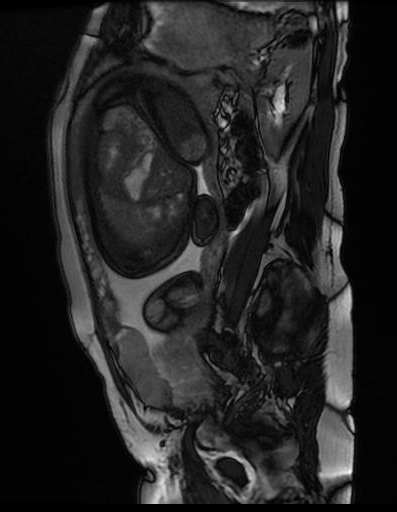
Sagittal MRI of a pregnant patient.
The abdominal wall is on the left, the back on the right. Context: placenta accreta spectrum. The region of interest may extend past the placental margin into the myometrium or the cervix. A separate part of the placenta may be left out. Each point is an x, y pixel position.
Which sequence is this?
Balanced steady-state free precession.
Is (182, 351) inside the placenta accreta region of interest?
Yes, it is inside.
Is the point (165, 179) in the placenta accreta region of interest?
No, it is outside.
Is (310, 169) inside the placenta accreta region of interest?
No.